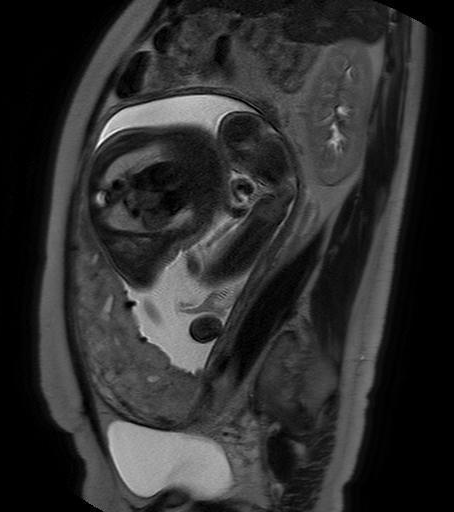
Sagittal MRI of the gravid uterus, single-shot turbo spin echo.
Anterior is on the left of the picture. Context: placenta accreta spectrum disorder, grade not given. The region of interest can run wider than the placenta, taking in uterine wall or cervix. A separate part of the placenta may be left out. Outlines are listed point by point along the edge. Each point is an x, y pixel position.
Placenta accreta region of interest: outline 83,211 125,293 138,335 163,355 168,372 204,372 199,403 180,423 147,426 123,418 97,395 72,308 76,222.
The region spans about 40% of the picture's height.